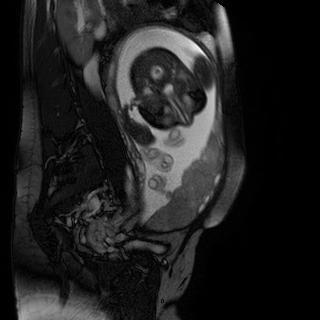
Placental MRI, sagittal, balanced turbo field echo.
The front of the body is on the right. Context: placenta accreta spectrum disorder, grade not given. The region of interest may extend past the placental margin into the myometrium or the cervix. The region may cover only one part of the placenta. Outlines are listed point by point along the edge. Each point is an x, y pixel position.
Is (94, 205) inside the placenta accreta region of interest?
No, it is outside.
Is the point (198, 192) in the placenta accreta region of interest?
Yes.
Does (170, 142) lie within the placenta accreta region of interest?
No.
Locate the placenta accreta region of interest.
Placenta accreta region of interest: outline (214, 133) (171, 201) (154, 213) (144, 229) (178, 229) (205, 206) (217, 183) (224, 155) (223, 139).